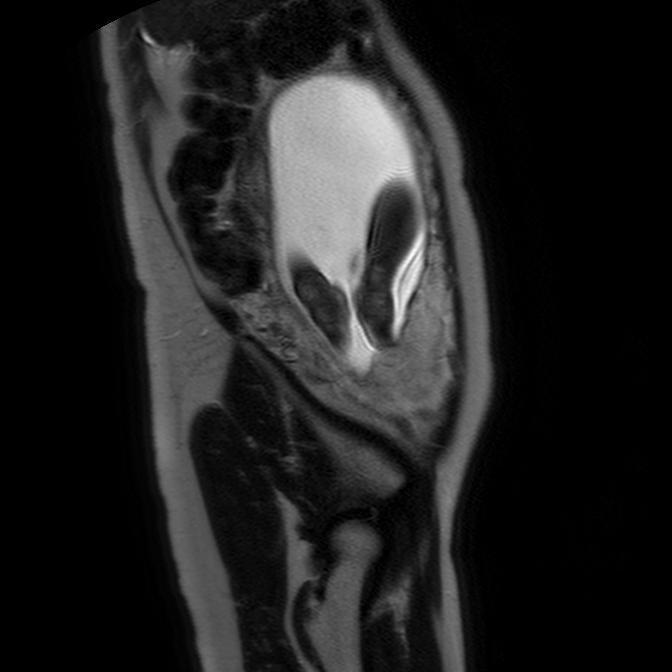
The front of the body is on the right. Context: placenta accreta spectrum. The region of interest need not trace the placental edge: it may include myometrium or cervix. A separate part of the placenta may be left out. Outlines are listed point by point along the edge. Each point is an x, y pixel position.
Sagittal MRI of the gravid uterus, single-shot fast spin echo.
- The placenta accreta region of interest spans about 30% of the picture's height.
- At its thickest the region measures about 35% of its long extent.
Position of the placenta accreta region of interest: outline 439,209 431,265 404,334 376,352 368,374 341,378 380,412 413,425 442,412 452,375 455,284.